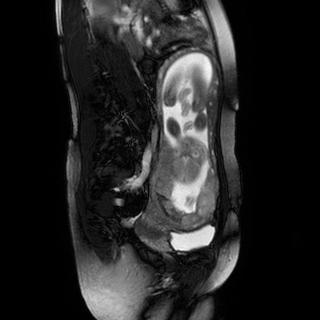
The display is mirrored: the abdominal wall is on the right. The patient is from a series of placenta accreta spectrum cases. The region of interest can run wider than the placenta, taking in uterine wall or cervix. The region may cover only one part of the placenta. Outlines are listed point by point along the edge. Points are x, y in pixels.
Sagittal MRI of the gravid uterus, balanced turbo field echo.
Position of the placenta accreta region of interest: outline (159, 132) (159, 146) (152, 159) (148, 200) (134, 222) (136, 232) (143, 239) (152, 242) (167, 241) (170, 230) (193, 230) (214, 220) (213, 212) (218, 193) (216, 172) (211, 167) (200, 189) (198, 208) (193, 213) (182, 213) (173, 206) (171, 149).
Measurements: The region spans about 35% of the picture's height. It fills about 4% of the picture.